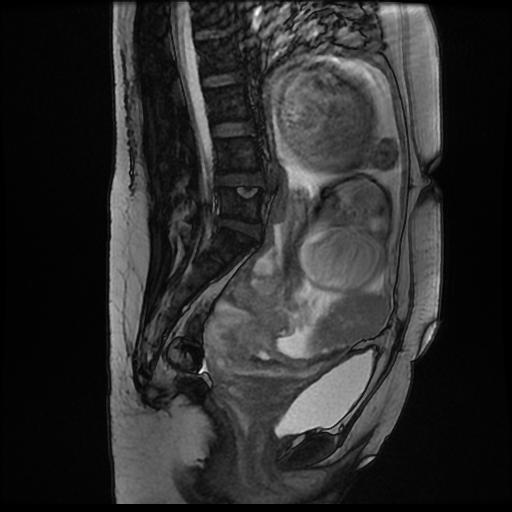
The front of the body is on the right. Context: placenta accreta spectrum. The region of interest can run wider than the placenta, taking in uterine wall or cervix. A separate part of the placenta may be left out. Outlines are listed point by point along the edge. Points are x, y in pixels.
Sagittal MRI of a pregnant patient, balanced steady-state free precession.
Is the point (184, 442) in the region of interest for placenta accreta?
No, it lies outside the region.
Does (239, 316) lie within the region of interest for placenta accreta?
Yes, it lies within the region.
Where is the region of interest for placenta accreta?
Region of interest for placenta accreta: outline 281,170 263,241 217,299 205,328 216,392 271,424 281,420 295,398 347,350 377,333 390,317 390,300 383,293 351,295 335,301 319,317 310,339 311,352 302,360 285,356 276,347 277,340 299,324 300,299 294,288 301,277 293,246 305,199 300,189 285,183.